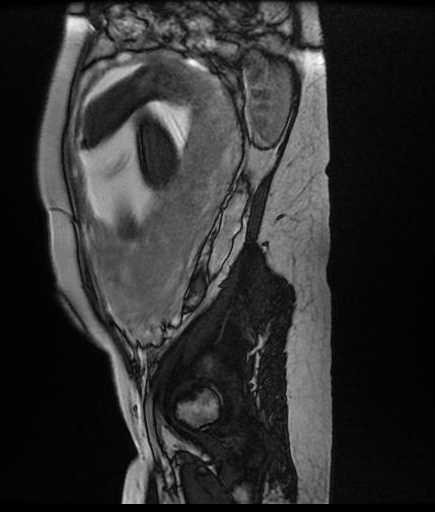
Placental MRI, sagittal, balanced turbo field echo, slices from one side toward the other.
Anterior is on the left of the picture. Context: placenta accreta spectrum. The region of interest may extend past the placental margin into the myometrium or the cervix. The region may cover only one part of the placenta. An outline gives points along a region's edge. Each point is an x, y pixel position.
Image 1: placenta accreta region of interest, outline 192,57 230,94 243,153 185,292 180,322 164,325 158,345 137,341 131,347 106,309 82,239 81,213 111,240 133,244 142,236 193,126 200,79.
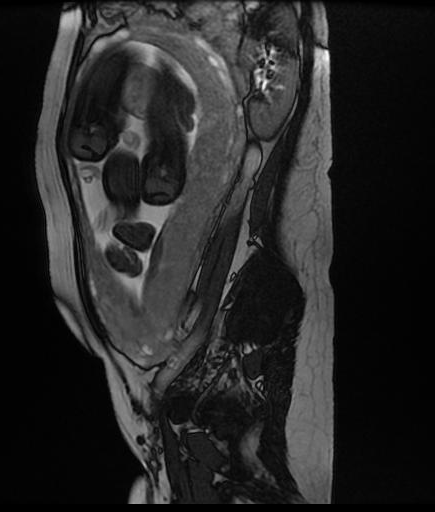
Image 2: region of interest, outline 150,23 200,33 219,54 243,110 245,147 201,251 170,351 147,368 116,350 102,330 88,289 86,244 89,233 109,278 141,308 160,231 187,190 200,116 194,77 165,49 124,37 133,25.
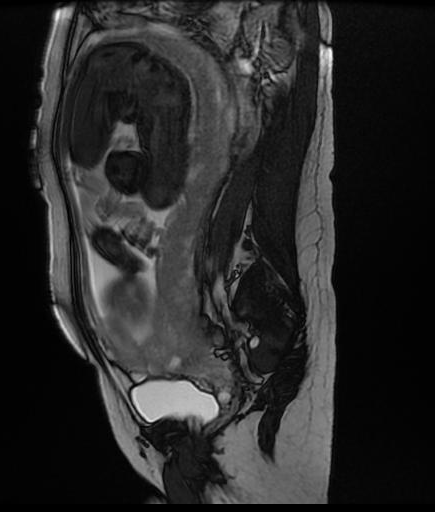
Image 3: region of interest, outline 150,21 170,24 189,35 220,64 234,87 238,125 229,144 231,167 209,215 202,249 203,322 210,345 181,377 144,377 139,382 104,356 91,327 104,318 119,326 136,346 157,333 153,321 165,222 188,198 198,121 198,102 187,71 154,47 107,36.
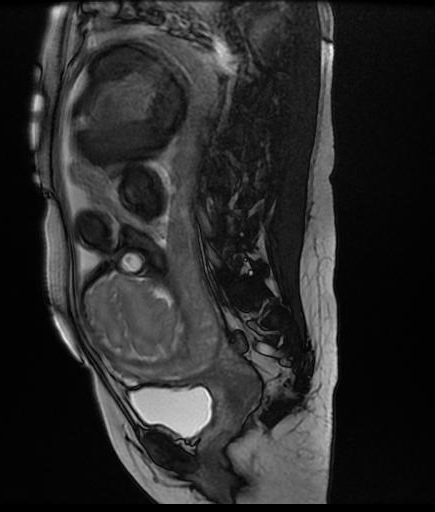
Image 4: region of interest, outline 164,34 208,46 220,60 225,83 218,117 202,155 194,207 203,267 227,338 262,382 258,403 251,409 226,404 209,380 172,386 137,374 182,360 190,340 187,313 167,246 172,168 190,109 192,84 185,66 155,38.
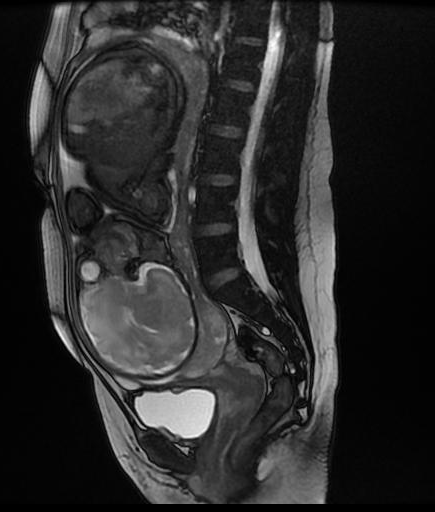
Image 5: region of interest, outline 150,32 196,50 205,63 209,85 188,176 188,232 197,277 205,294 227,312 242,355 263,368 266,395 256,408 215,387 174,384 190,363 202,325 191,284 173,257 170,243 179,210 174,167 176,142 186,113 189,89 183,69 161,48.
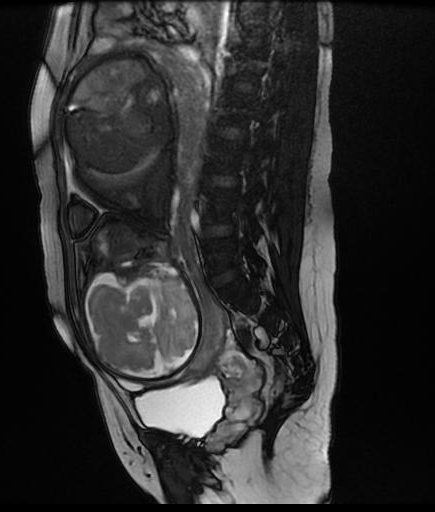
Image 6: region of interest, outline 149,39 166,44 188,56 204,84 207,142 187,216 201,273 220,301 225,315 222,347 214,364 201,375 191,379 180,379 190,370 199,353 204,340 206,315 175,235 177,212 183,192 178,181 178,157 183,133 182,104 174,74 154,48 143,41.
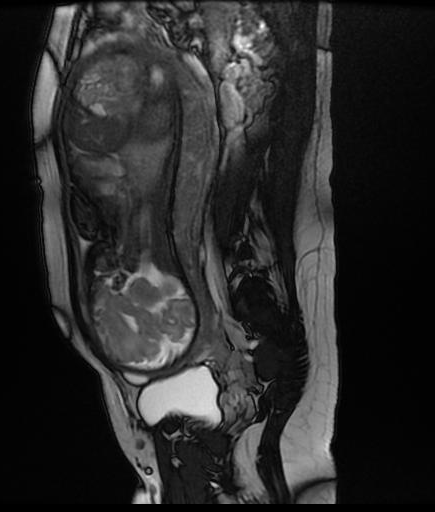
Image 7: region of interest, outline 174,52 206,101 215,139 203,230 203,272 213,315 213,334 209,353 203,359 185,363 195,348 202,322 199,299 182,263 172,224 184,119 180,81 172,58.
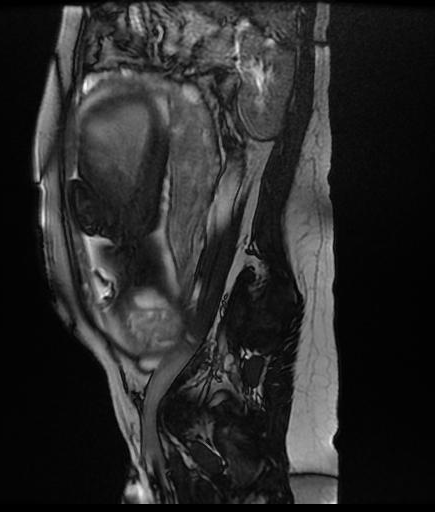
Image 8: region of interest, outline 184,83 194,83 207,104 220,162 187,299 183,299 166,229 173,175 172,89.